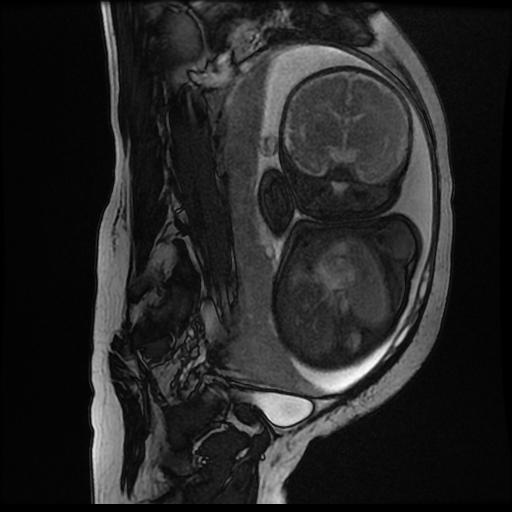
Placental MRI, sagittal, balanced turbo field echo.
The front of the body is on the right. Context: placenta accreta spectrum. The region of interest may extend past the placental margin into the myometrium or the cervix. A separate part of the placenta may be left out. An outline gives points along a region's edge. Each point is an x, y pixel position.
The placental region of interest takes up about 5% of the picture's area.
Position of the placental region of interest: outline 267,52 242,63 218,127 218,174 237,289 233,321 220,339 220,365 238,382 321,396 296,374 276,337 268,309 272,270 256,236 253,151.